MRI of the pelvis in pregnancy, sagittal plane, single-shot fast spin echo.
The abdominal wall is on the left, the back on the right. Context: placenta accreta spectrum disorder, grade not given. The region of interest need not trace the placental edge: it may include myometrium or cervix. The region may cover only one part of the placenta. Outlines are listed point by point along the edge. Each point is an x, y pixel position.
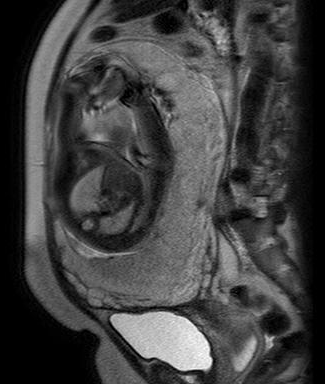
Position of the region of interest for placenta accreta: outline (114, 41) (173, 48) (202, 73) (218, 100) (225, 130) (224, 164) (212, 207) (216, 237) (207, 297) (256, 318) (264, 347) (243, 373) (225, 366) (211, 340) (176, 309) (89, 305) (66, 283) (49, 214) (74, 251) (95, 258) (125, 257) (143, 251) (156, 232) (178, 177) (174, 105) (134, 61) (93, 47).
The region spans about 85% of the picture's height. It takes up about 18% of the picture's area.